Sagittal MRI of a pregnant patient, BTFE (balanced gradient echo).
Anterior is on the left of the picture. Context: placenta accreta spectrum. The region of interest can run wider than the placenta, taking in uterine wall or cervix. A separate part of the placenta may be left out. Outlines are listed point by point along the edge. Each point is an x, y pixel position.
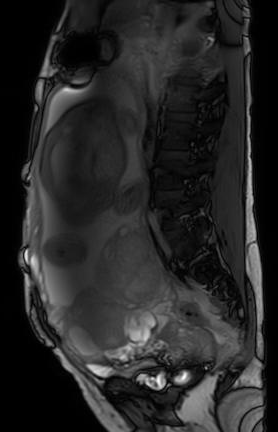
Region of interest for placenta accreta: outline 143,213 176,296 175,314 184,324 210,332 213,357 195,354 173,365 165,355 152,354 119,368 88,363 71,351 48,319 46,302 70,308 95,284 104,247 116,234 139,232.
- The region fills about 11% of the picture.